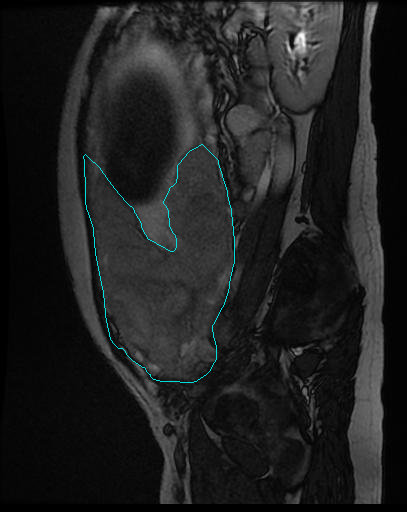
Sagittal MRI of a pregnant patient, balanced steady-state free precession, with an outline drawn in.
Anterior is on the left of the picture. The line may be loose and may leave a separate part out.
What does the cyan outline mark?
The placental region of interest. It takes up about 11% of the picture's area.